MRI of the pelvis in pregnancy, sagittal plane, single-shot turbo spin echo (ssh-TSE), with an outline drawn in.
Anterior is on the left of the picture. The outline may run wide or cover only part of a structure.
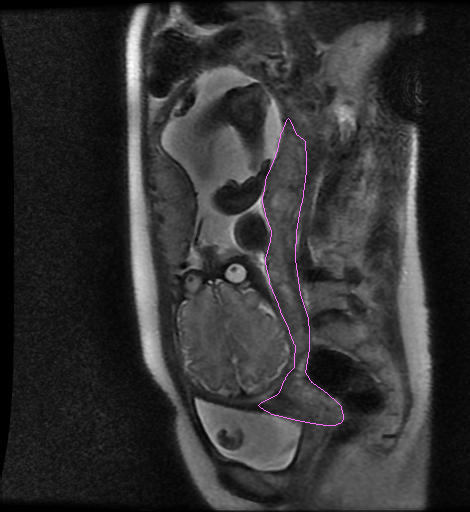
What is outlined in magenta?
The placental region of interest. It fills about 3% of the picture.